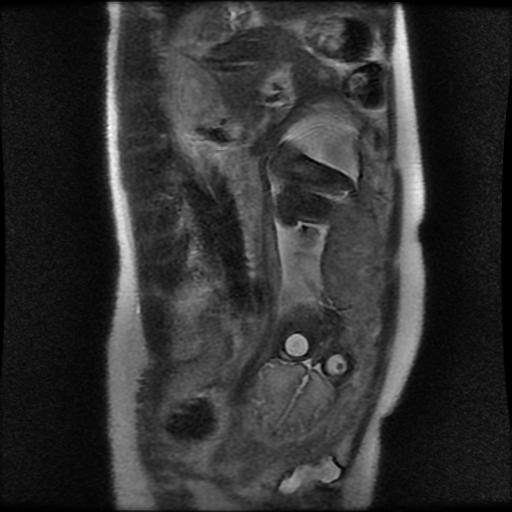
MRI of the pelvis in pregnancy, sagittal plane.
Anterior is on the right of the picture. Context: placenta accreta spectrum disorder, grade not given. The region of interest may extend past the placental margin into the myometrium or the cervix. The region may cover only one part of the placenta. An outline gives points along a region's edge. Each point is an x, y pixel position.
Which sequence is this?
Single-shot turbo spin echo.
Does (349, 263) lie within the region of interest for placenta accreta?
Yes, it lies within the region.
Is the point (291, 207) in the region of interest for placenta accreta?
No, it lies outside the region.
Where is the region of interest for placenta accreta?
Region of interest for placenta accreta: outline 371,145 362,145 364,175 359,202 330,234 324,259 333,292 358,343 362,364 358,387 341,414 293,448 263,451 228,436 219,476 234,489 249,488 267,472 291,463 317,464 340,440 378,370 391,168 389,148.